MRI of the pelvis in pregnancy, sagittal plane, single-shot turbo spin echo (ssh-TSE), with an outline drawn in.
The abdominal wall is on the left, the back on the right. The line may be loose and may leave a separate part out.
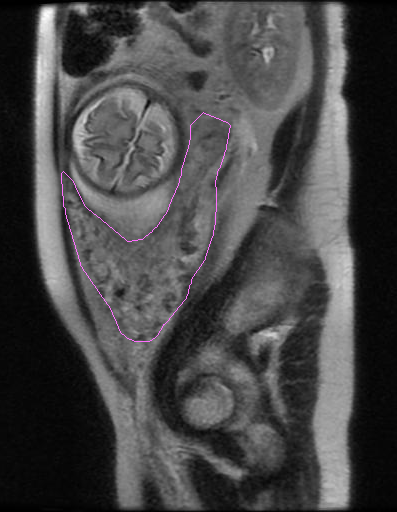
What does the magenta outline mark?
The placenta accreta region of interest. It fills about 7% of the picture. From top to bottom the region covers roughly 45% of the picture.